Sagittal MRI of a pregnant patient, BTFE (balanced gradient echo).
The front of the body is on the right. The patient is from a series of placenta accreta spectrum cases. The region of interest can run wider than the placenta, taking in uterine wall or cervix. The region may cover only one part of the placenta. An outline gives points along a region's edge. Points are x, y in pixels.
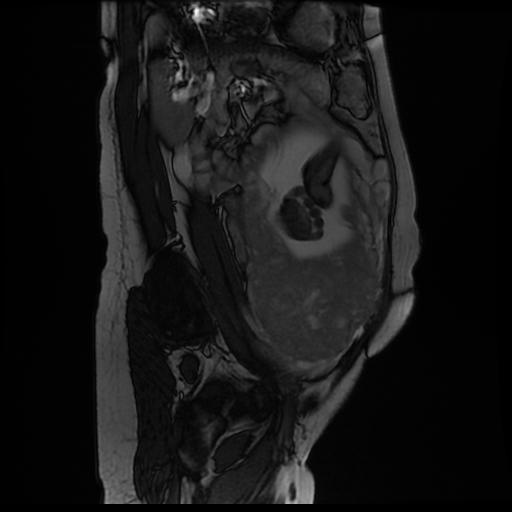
From top to bottom the placental region of interest covers roughly 35% of the picture. It fills about 5% of the picture.
{"placental region of interest": "outline (247, 170) (244, 205) (258, 311) (274, 340) (292, 355) (309, 359) (330, 356) (342, 347) (365, 312) (375, 278) (363, 251) (352, 199) (356, 232) (338, 245) (297, 255) (277, 231) (254, 174)"}